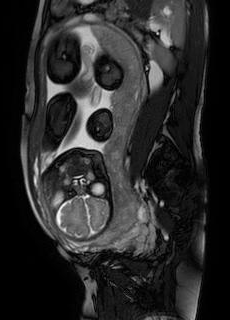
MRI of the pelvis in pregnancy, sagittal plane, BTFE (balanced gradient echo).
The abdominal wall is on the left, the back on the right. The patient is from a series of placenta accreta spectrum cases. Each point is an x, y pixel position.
Position of the paraspinal muscle: (192, 36).
Position of the fetal limb: (66, 43).
Position of the placenta: (124, 48).
Position of the maternal kidney: (165, 57).
Position of the umbilical cord: (101, 99).
Position of the amniotic fluid: (81, 139).
Position of the fetal brain: (80, 215).